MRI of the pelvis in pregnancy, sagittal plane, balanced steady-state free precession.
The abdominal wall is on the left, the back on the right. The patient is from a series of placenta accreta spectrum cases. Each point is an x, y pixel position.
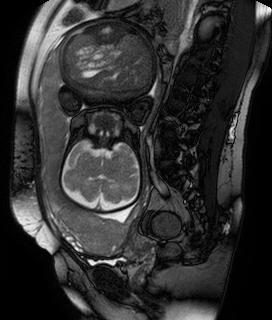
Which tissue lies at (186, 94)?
Maternal bowel.
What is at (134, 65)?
Fetal trunk.
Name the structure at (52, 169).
Placenta.
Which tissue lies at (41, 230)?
Subcutaneous fat.
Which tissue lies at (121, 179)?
Fetal brain.